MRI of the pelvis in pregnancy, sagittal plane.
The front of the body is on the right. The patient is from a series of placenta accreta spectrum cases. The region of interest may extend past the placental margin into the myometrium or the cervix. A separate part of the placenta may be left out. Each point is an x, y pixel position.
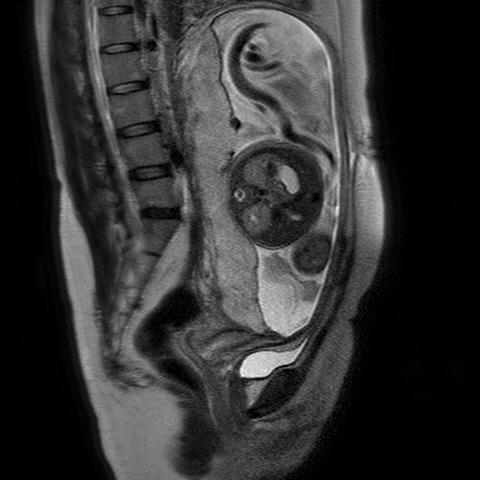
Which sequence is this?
Single-shot turbo spin echo (ssh-TSE).
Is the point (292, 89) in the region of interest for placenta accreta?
No, it is outside.
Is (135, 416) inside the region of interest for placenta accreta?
No, it lies outside the region.
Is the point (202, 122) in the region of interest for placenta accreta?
Yes.